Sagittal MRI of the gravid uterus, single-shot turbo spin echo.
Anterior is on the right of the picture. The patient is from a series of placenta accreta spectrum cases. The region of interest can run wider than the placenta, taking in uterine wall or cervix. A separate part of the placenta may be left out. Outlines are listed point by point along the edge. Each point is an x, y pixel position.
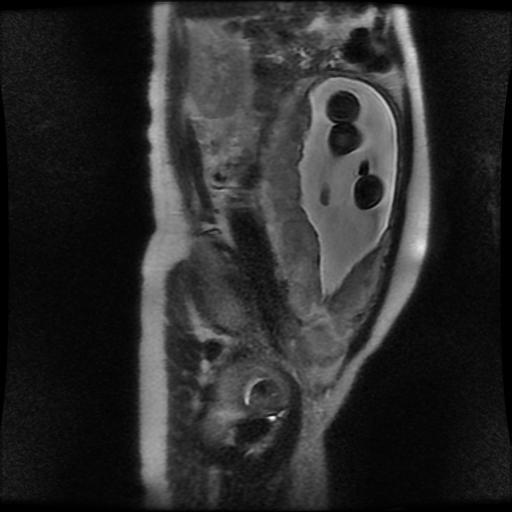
Placenta accreta region of interest: outline 301,79 276,105 257,159 257,172 284,306 282,343 291,361 313,363 337,357 354,341 374,310 388,276 390,234 388,228 379,249 355,266 333,298 320,299 318,245 297,202 294,165 300,157 300,134 308,122.
The region spans about 55% of the picture's height.